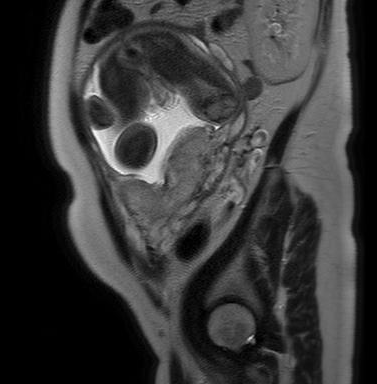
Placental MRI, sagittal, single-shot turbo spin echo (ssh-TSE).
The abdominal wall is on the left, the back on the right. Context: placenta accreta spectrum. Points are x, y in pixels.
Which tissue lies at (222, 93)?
Fetal limb.
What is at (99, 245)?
Subcutaneous fat.
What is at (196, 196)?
Myometrium.
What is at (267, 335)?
Gluteal muscle.
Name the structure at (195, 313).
Iliopsoas muscle.